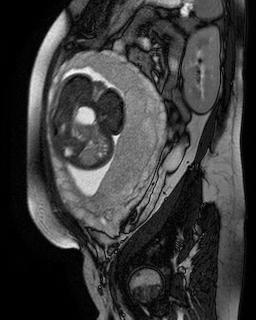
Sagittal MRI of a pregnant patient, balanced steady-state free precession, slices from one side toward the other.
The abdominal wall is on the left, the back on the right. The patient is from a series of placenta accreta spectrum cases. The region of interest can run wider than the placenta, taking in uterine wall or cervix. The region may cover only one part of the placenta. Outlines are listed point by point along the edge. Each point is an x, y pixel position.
Image 1: placental region of interest, outline (93, 50) (114, 52) (143, 73) (163, 100) (166, 118) (164, 144) (144, 194) (133, 208) (121, 210) (95, 226) (80, 221) (80, 206) (97, 194) (109, 169) (122, 137) (127, 105) (125, 92) (90, 65) (64, 69) (75, 54).
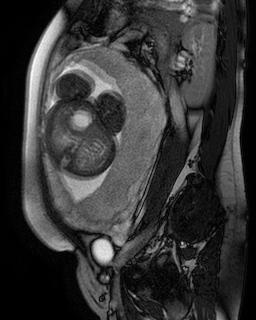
Image 2: region of interest, outline (94, 45) (112, 47) (145, 66) (167, 96) (169, 119) (132, 216) (98, 232) (79, 229) (64, 219) (107, 177) (128, 123) (127, 103) (117, 82) (93, 63) (84, 59) (74, 62) (70, 56).
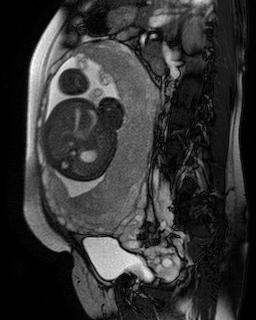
Image 3: region of interest, outline (97, 40) (127, 45) (143, 63) (160, 95) (150, 161) (136, 205) (110, 235) (102, 236) (70, 232) (55, 220) (42, 179) (49, 170) (71, 201) (96, 188) (114, 159) (127, 110) (114, 75) (78, 50).
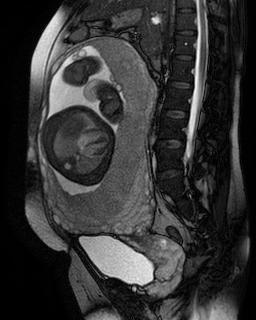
Image 4: region of interest, outline (100, 36) (129, 42) (145, 58) (159, 93) (147, 136) (154, 220) (148, 232) (138, 237) (64, 232) (53, 224) (45, 201) (40, 165) (49, 168) (61, 190) (71, 195) (95, 191) (108, 173) (125, 113) (125, 94) (89, 41).
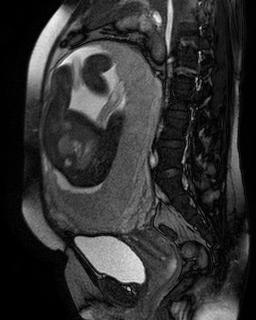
Image 5: region of interest, outline (99, 40) (132, 42) (141, 47) (151, 71) (163, 84) (158, 125) (146, 159) (155, 202) (153, 226) (178, 253) (180, 272) (170, 278) (158, 275) (123, 239) (113, 234) (73, 234) (58, 227) (47, 213) (43, 185) (50, 170) (61, 191) (96, 194) (106, 185) (118, 152) (127, 93) (112, 55) (105, 48) (85, 45).
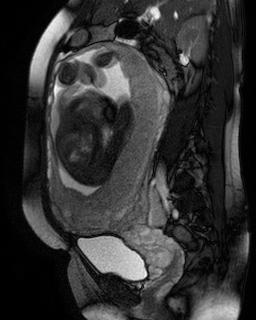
Image 6: region of interest, outline (110, 41) (125, 44) (144, 55) (165, 80) (172, 94) (171, 109) (152, 155) (151, 174) (147, 185) (155, 190) (167, 218) (162, 223) (162, 231) (173, 238) (183, 250) (181, 266) (165, 269) (151, 265) (117, 235) (84, 236) (68, 232) (49, 209) (47, 129) (59, 181) (65, 187) (87, 196) (105, 185) (135, 127) (131, 84) (119, 64) (119, 55) (105, 46).
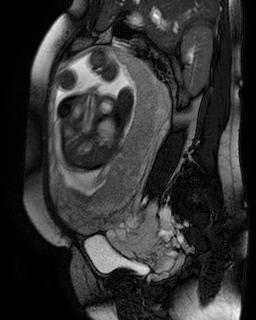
Image 7: region of interest, outline (117, 49) (133, 53) (154, 70) (169, 87) (172, 105) (171, 125) (141, 195) (141, 204) (157, 224) (157, 239) (150, 255) (132, 260) (111, 246) (101, 233) (86, 234) (68, 224) (54, 207) (48, 184) (51, 163) (65, 186) (92, 197) (114, 171) (126, 144) (137, 98) (132, 74) (121, 62).
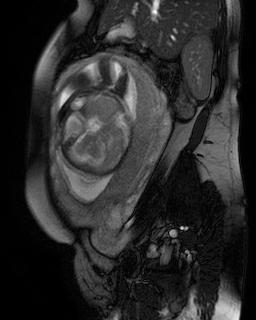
Image 8: region of interest, outline (123, 54) (153, 68) (153, 80) (168, 95) (171, 126) (159, 160) (135, 205) (125, 247) (117, 257) (111, 257) (97, 251) (92, 245) (89, 236) (90, 209) (126, 159) (137, 131) (139, 90) (136, 78) (117, 57).